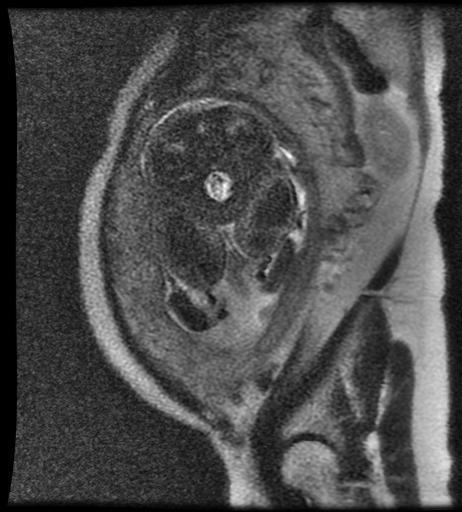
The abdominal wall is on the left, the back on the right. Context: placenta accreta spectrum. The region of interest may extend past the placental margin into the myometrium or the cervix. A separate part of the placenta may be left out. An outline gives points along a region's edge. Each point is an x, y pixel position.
Sagittal MRI of the gravid uterus, single-shot turbo spin echo (ssh-TSE), slices from one side toward the other.
Image 1: placental region of interest, outline 110,206 155,258 173,317 197,336 244,347 260,361 235,387 200,394 173,380 145,351 121,305 106,246.
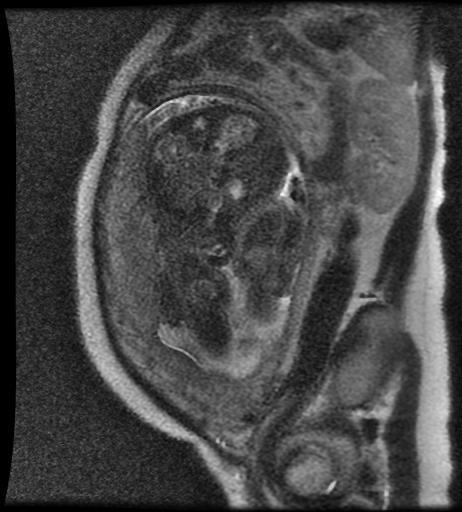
Image 2: region of interest, outline 115,166 148,215 156,260 155,331 201,370 220,374 246,377 281,347 283,378 263,415 227,424 201,411 164,385 126,342 104,278 106,198.
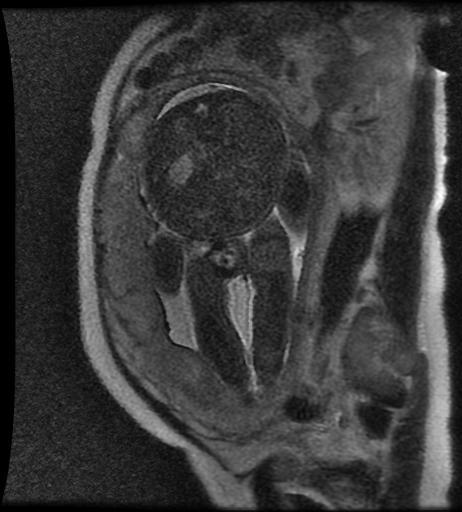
Image 3: region of interest, outline 120,160 132,169 149,216 148,265 174,340 247,403 285,394 281,409 260,428 234,433 178,412 134,366 118,341 102,275 97,214 98,192 107,172.
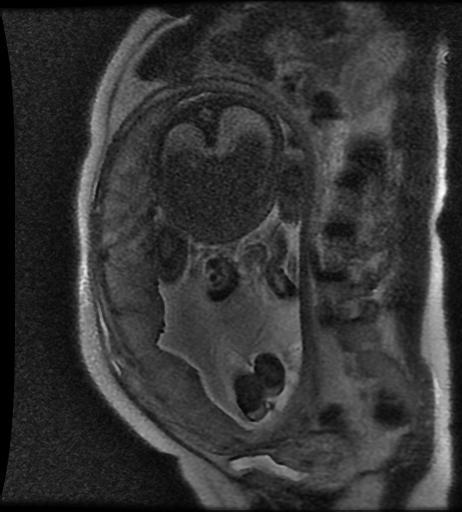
Image 4: region of interest, outline 144,155 154,160 151,280 164,312 152,341 196,367 205,390 246,429 283,443 255,452 214,452 169,429 126,386 107,326 94,232 112,164 107,160.
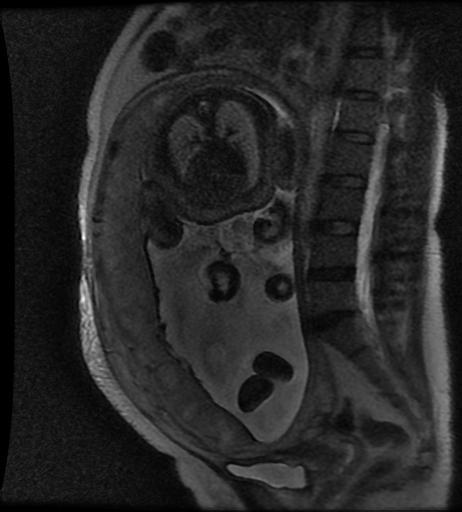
Image 5: region of interest, outline 129,150 136,165 151,287 169,349 211,402 227,411 259,443 292,444 303,436 322,433 351,436 359,448 349,469 326,469 279,452 243,458 201,446 189,440 147,392 110,338 93,291 96,223 109,166.
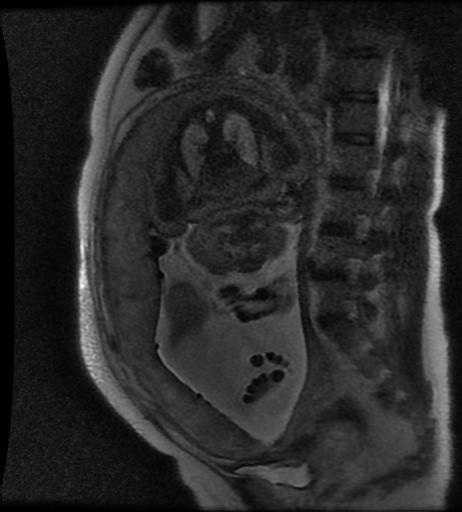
Image 6: region of interest, outline 141,117 149,238 159,270 153,347 189,389 277,455 225,457 189,440 148,392 112,326 98,264 103,205 118,151.
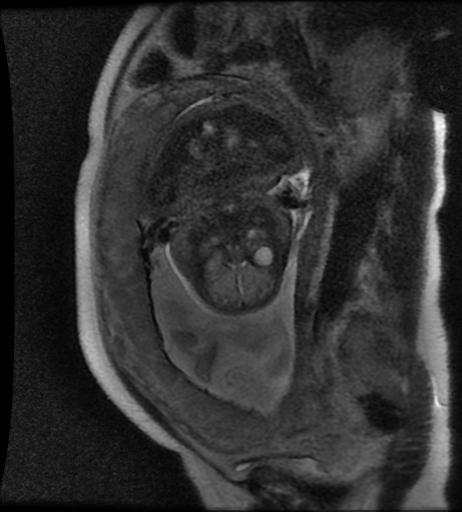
Image 7: region of interest, outline 108,188 136,222 144,243 152,319 165,355 183,383 244,416 264,413 302,426 282,438 237,450 207,443 168,411 132,371 107,327 100,208.
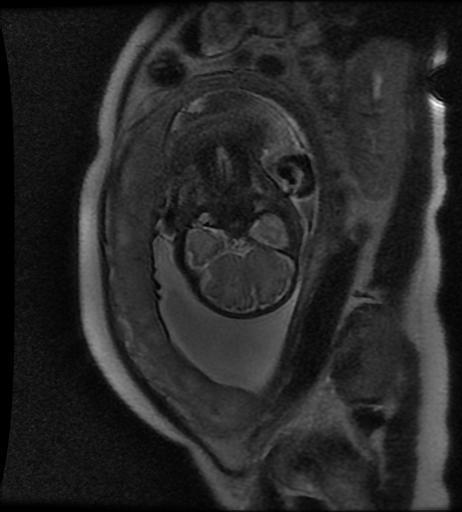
Image 8: region of interest, outline 116,168 145,228 175,357 218,387 269,404 244,429 204,431 176,409 139,366 116,320 106,222.
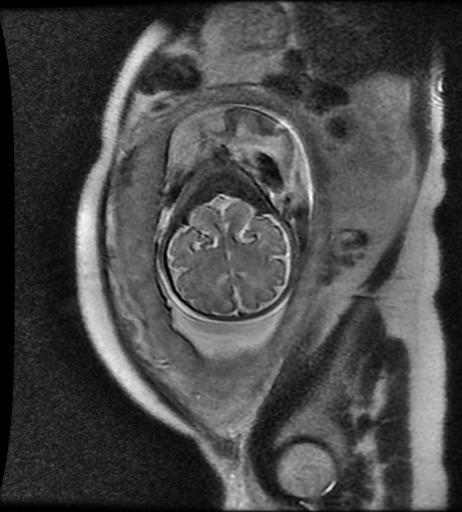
Image 9: region of interest, outline 165,122 173,128 151,273 174,325 205,364 253,361 274,352 274,366 236,406 186,393 158,375 137,348 107,265 107,192 128,145.
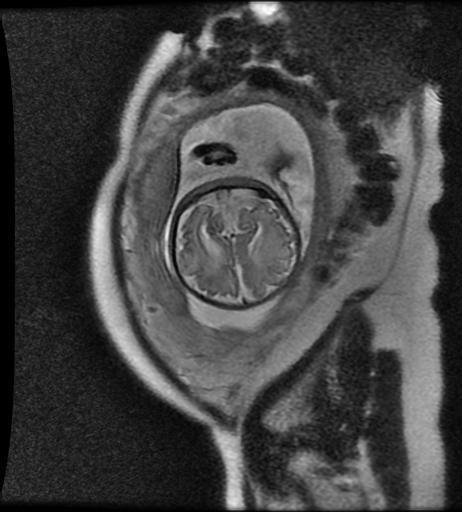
Image 10: region of interest, outline 177,140 175,188 161,252 185,313 231,328 271,331 255,368 210,381 158,352 127,294 125,280 120,224 124,200 137,168.